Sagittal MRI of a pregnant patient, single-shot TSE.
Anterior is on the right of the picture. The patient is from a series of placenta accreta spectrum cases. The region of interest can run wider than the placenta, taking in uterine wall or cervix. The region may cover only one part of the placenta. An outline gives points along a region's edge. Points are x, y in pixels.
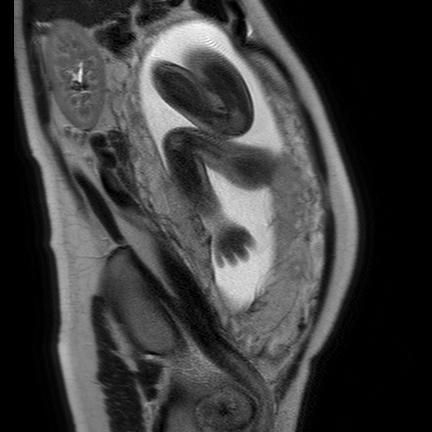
Placenta accreta region of interest: outline (290, 155) (281, 157) (274, 188) (272, 286) (264, 303) (238, 317) (228, 312) (212, 282) (208, 237) (189, 206) (162, 169) (134, 159) (144, 204) (205, 290) (220, 331) (248, 355) (274, 356) (294, 342) (312, 314) (323, 279) (328, 233) (323, 194).
The region spans about 45% of the picture's height. It takes up about 8% of the picture's area.